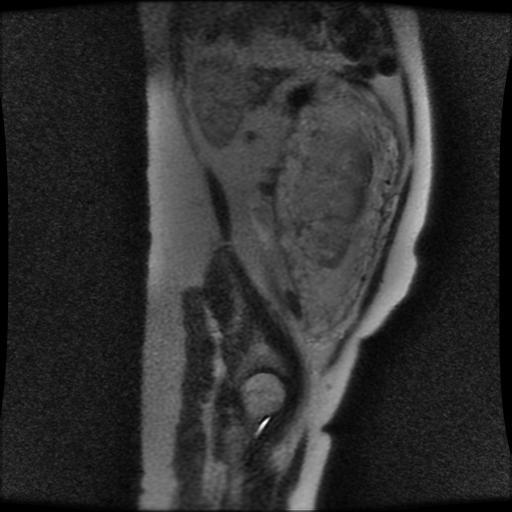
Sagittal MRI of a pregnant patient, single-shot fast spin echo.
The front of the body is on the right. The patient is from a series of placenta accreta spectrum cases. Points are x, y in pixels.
Maternal bowel: (313, 65).
Placenta: (355, 184).
Subcutaneous fat: (177, 194) and (169, 358).
Iliopsoas muscle: (257, 315).